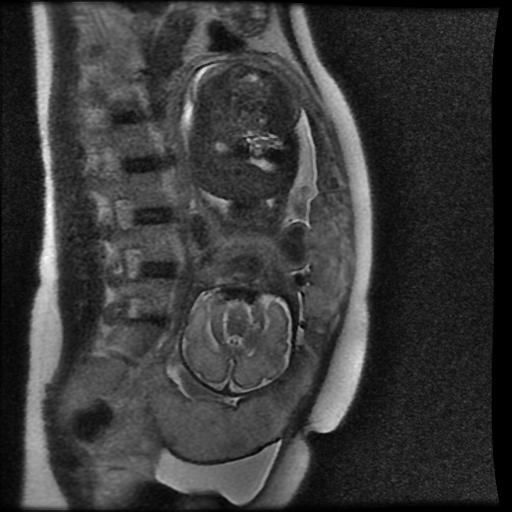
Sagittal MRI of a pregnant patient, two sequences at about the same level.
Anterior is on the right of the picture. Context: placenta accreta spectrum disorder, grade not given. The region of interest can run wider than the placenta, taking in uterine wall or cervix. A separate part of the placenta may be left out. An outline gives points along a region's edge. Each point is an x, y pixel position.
Image 1, single-shot TSE: placental region of interest, outline (329, 201) (313, 204) (306, 337) (294, 364) (270, 390) (239, 403) (190, 400) (165, 368) (163, 341) (125, 407) (138, 440) (154, 448) (161, 442) (182, 459) (208, 464) (260, 450) (283, 435) (333, 346) (350, 285) (346, 230).
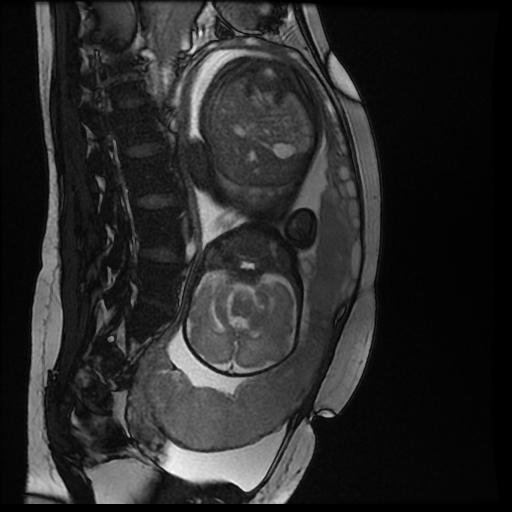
Image 2, balanced turbo field echo: region of interest, outline (322, 195) (318, 272) (310, 291) (308, 329) (302, 345) (284, 364) (243, 381) (227, 395) (213, 387) (192, 386) (156, 344) (140, 363) (129, 396) (125, 416) (132, 436) (160, 447) (164, 440) (159, 427) (183, 446) (221, 449) (278, 429) (297, 409) (321, 368) (332, 326) (346, 311) (361, 257) (353, 222) (336, 201).